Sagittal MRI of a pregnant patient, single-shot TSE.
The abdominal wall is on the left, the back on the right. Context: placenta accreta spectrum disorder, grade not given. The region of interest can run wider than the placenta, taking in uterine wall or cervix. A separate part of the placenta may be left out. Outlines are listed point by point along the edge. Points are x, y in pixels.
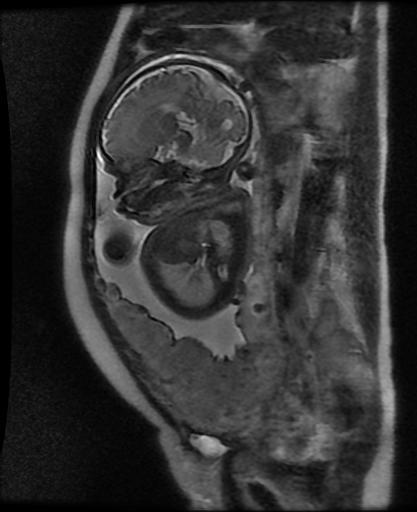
Placental region of interest: outline (261, 147) (270, 171) (284, 406) (276, 424) (254, 441) (231, 441) (192, 432) (153, 391) (109, 319) (102, 283) (115, 287) (149, 324) (162, 327) (171, 347) (197, 342) (213, 358) (246, 347) (238, 310) (254, 236).
From top to bottom the region covers roughly 55% of the picture.